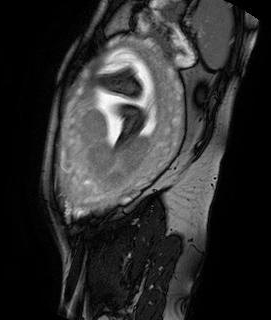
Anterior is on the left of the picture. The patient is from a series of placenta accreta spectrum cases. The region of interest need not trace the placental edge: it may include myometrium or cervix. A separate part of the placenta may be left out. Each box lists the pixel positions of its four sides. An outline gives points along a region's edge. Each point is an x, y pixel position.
MRI of the pelvis in pregnancy, sagittal plane, balanced turbo field echo, slices from one side toward the other.
Image 1: region of interest for placenta accreta, box left=59, top=110, right=148, bottom=214.
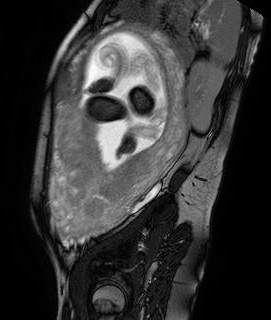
Image 2: region of interest, outline (68, 101) (87, 115) (105, 168) (114, 169) (156, 147) (154, 176) (127, 217) (94, 235) (74, 240) (65, 239) (57, 229) (49, 197) (52, 139).
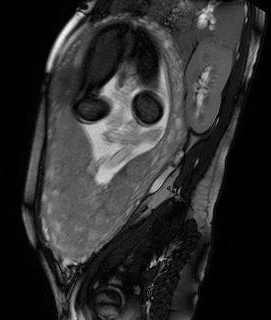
Image 3: region of interest, outline (64, 106) (87, 137) (86, 171) (98, 185) (106, 187) (111, 178) (150, 152) (148, 188) (134, 215) (117, 237) (85, 263) (57, 264) (39, 220) (45, 191) (45, 141).
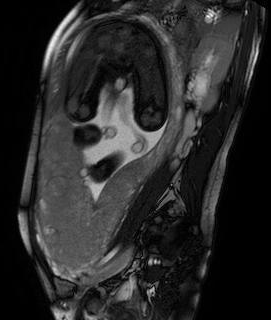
Image 4: region of interest, outline (57, 113) (69, 116) (74, 142) (82, 153) (79, 177) (95, 206) (99, 192) (111, 178) (154, 147) (143, 184) (117, 232) (90, 273) (78, 282) (58, 278) (52, 270) (39, 246) (34, 218) (41, 142).
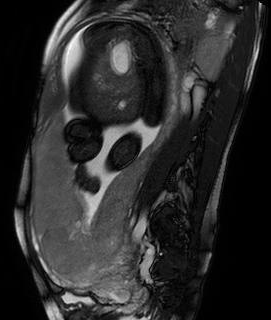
Image 5: region of interest, outline (61, 111) (61, 131) (87, 230) (111, 182) (151, 146) (127, 226) (136, 286) (124, 303) (98, 302) (88, 294) (74, 295) (55, 284) (34, 247) (29, 228) (33, 166).
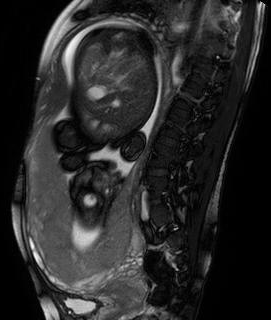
Image 6: region of interest, outline (47, 126) (50, 148) (66, 186) (69, 240) (77, 252) (89, 253) (97, 244) (125, 184) (138, 168) (135, 222) (143, 247) (140, 274) (147, 283) (136, 308) (105, 306) (89, 298) (66, 295) (50, 286) (34, 260) (25, 220) (27, 167).
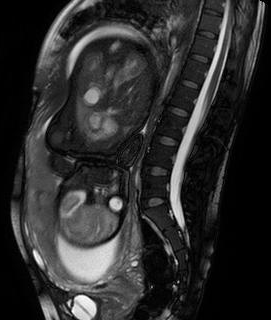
Image 7: region of interest, outline (38, 129) (53, 174) (53, 248) (66, 274) (81, 283) (106, 276) (113, 265) (133, 175) (141, 281) (141, 293) (133, 304) (124, 307) (109, 297) (62, 289) (32, 257) (24, 234) (25, 150) (32, 132).
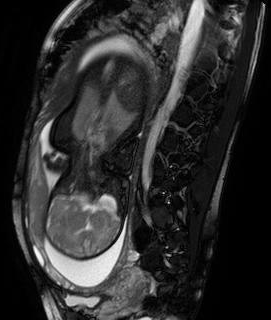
Image 8: region of interest, box left=26, top=141, right=45, bottom=248.